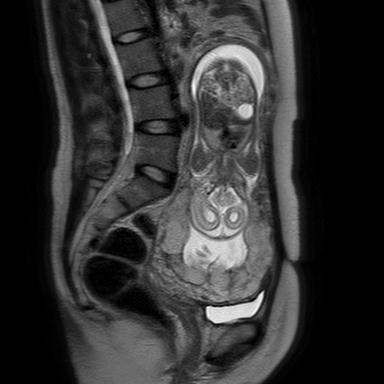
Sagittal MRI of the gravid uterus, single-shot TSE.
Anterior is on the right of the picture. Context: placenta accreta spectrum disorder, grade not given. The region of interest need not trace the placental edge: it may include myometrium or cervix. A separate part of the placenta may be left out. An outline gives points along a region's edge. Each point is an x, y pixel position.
The placental region of interest spans about 35% of the picture's height. It takes up about 6% of the picture's area.
{"placental region of interest": "outline 264,168 253,190 254,218 245,228 247,262 243,267 228,269 216,263 205,270 194,268 182,259 188,237 190,194 188,173 182,170 164,209 146,270 146,277 163,306 182,309 208,302 246,300 262,286 273,269 274,251 272,212"}